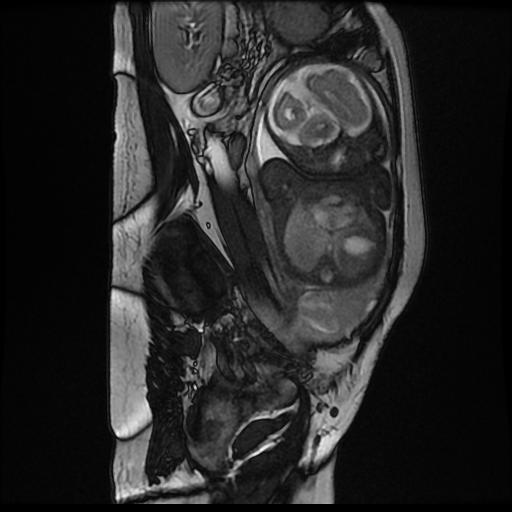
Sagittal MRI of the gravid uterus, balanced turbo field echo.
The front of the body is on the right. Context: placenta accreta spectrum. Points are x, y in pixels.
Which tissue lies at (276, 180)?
Fetal limb.
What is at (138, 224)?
Subcutaneous fat.
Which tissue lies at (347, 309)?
Placenta.
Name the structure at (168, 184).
Paraspinal muscle.
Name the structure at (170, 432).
Gluteal muscle.